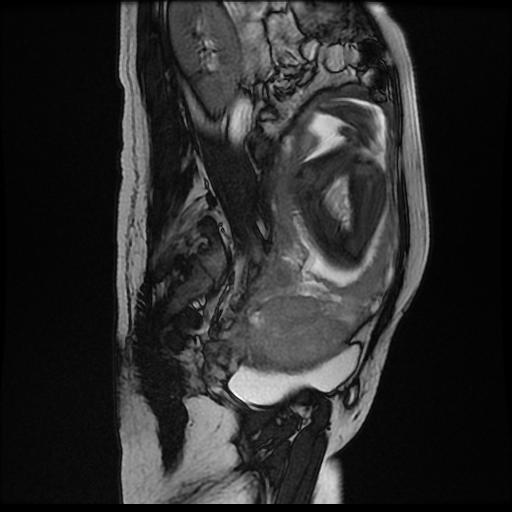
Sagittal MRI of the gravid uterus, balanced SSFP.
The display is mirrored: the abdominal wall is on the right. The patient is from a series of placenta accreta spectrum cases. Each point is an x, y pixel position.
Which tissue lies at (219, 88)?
Maternal kidney.
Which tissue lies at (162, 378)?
Gluteal muscle.
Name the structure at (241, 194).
Iliopsoas muscle.
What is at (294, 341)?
Placenta.
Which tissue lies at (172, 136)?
Paraspinal muscle.